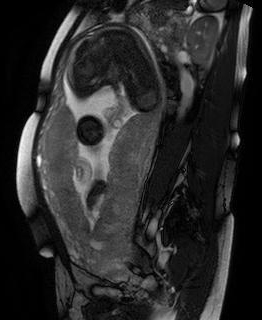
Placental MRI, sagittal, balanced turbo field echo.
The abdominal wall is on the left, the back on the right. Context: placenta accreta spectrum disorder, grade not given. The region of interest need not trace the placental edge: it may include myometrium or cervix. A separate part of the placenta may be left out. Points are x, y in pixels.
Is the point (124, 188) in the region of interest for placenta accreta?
Yes, it is inside.
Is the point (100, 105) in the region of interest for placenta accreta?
No, it is outside.
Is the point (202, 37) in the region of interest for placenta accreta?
No, it lies outside the region.